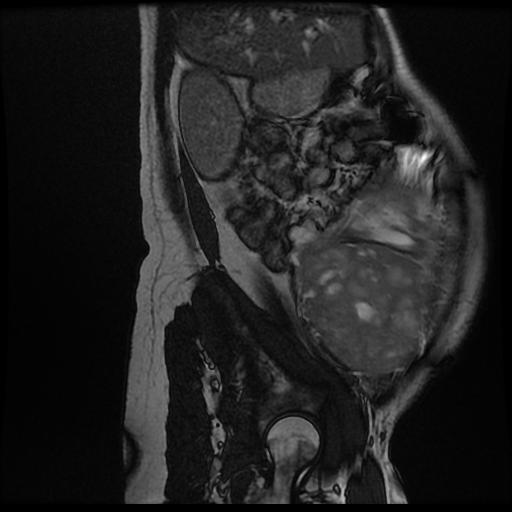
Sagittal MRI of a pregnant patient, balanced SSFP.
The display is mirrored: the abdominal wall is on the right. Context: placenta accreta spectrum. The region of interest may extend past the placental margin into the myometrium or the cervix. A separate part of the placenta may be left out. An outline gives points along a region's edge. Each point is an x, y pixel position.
At its thickest the placental region of interest measures about 75% of its long extent. It fills about 6% of the picture.
Position of the placental region of interest: outline 355,239 306,239 292,253 298,302 322,346 369,380 399,370 425,346 446,312 451,270 426,253.